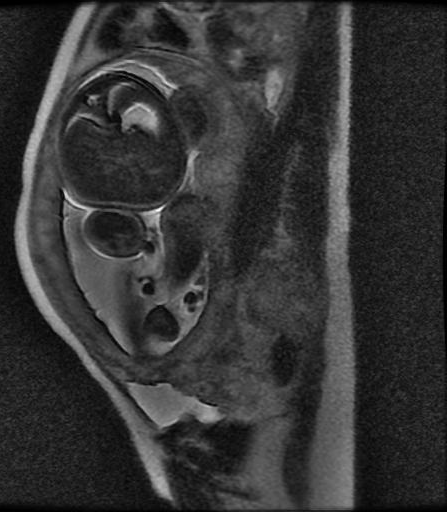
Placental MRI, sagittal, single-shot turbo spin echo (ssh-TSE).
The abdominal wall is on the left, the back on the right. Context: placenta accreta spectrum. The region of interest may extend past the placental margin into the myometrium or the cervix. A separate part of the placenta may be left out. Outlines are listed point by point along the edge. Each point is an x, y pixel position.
Position of the placental region of interest: outline 162,55 192,60 214,74 239,106 248,140 234,223 232,328 195,376 175,383 135,377 86,343 63,319 35,255 37,187 45,139 52,179 58,190 67,266 110,338 129,358 163,358 200,318 205,308 207,261 217,215 203,191 198,170 217,140 222,117 211,99 161,67.
The region takes up about 7% of the picture's area.